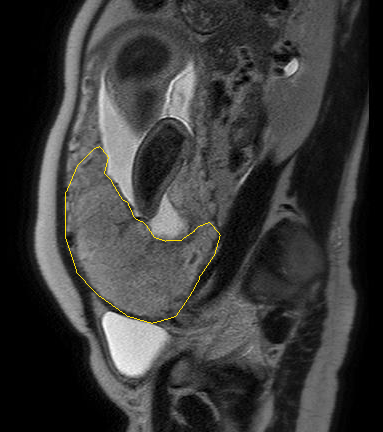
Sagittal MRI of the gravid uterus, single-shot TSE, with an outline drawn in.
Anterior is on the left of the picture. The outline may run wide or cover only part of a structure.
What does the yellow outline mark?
The placenta accreta region of interest. It takes up about 8% of the picture's area.